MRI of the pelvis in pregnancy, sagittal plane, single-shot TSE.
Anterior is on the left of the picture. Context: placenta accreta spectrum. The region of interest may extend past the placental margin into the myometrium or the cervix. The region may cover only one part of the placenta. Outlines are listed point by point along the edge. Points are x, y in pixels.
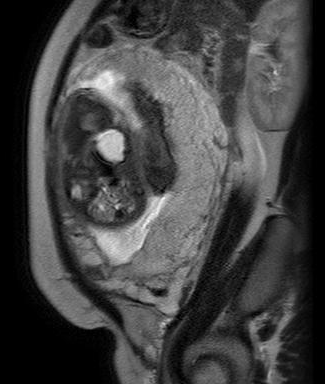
- From top to bottom the placenta accreta region of interest covers roughly 70% of the picture.
- At its thickest the region measures about 25% of its long extent.
Placenta accreta region of interest: outline 116,48 148,49 173,60 197,80 218,111 226,141 222,195 198,271 174,313 106,289 103,280 139,250 172,198 178,166 172,122 157,86 137,71 118,67 91,74 76,70.